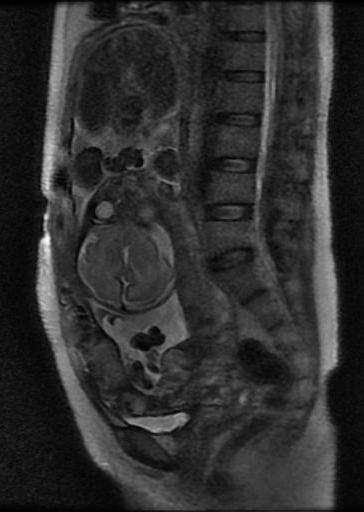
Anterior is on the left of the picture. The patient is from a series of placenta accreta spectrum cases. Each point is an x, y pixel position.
Sagittal MRI of the gravid uterus, single-shot turbo spin echo.
{"fetal brain": "(141, 256) and (108, 290)", "myometrium": "(199, 287)", "gluteal muscle": "(273, 460)"}